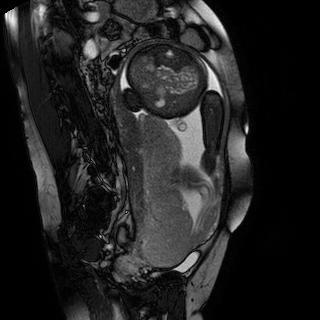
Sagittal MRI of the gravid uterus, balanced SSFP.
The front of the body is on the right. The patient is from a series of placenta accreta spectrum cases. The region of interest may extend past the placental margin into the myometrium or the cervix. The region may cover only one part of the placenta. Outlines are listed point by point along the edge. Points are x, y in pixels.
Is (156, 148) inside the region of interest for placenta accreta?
Yes, it is inside.
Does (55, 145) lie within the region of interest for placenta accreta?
No, it lies outside the region.
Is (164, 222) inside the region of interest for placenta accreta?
Yes, it is inside.
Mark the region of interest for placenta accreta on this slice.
Region of interest for placenta accreta: outline 143,114 134,120 124,116 118,119 137,234 135,245 119,266 132,274 178,264 215,231 219,218 218,204 211,209 202,231 189,235 190,216 169,177 179,157 179,139 164,120.